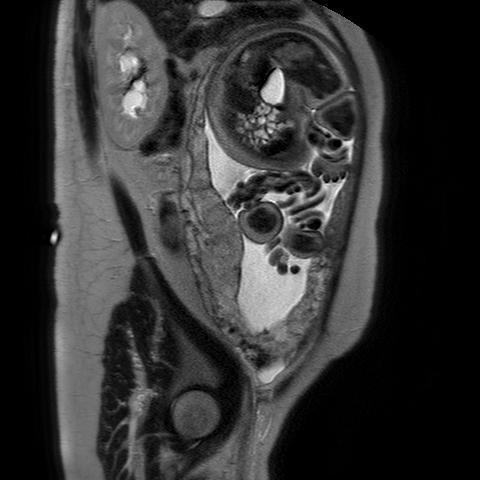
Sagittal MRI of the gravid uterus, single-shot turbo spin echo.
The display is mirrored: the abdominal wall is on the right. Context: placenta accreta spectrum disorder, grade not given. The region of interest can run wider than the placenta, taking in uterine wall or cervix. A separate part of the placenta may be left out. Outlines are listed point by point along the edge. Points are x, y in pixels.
Placental region of interest: outline (193, 124) (188, 126) (183, 162) (183, 211) (189, 255) (204, 305) (247, 355) (260, 361) (280, 355) (302, 337) (323, 295) (344, 189) (334, 203) (334, 225) (325, 231) (323, 249) (310, 262) (309, 287) (285, 321) (264, 336) (255, 335) (243, 327) (236, 310) (240, 227) (215, 194) (202, 130).
- The region fills about 5% of the picture.
- From top to bottom the region covers roughly 50% of the picture.